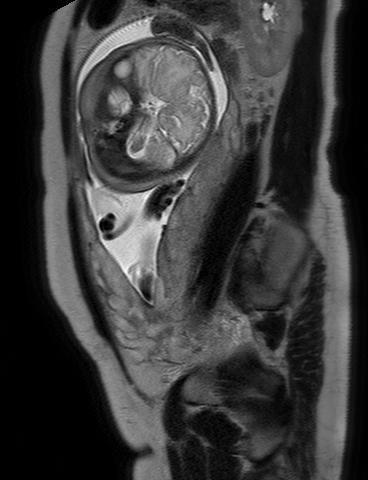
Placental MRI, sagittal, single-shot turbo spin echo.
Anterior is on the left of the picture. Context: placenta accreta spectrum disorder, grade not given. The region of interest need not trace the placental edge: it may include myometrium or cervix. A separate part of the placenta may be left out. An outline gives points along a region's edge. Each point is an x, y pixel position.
Position of the region of interest for placenta accreta: outline (233, 96) (240, 137) (229, 173) (201, 234) (184, 361) (161, 361) (133, 353) (110, 326) (86, 259) (80, 183) (98, 239) (143, 301) (155, 308) (162, 236) (220, 129).
From top to bottom the region covers roughly 55% of the picture.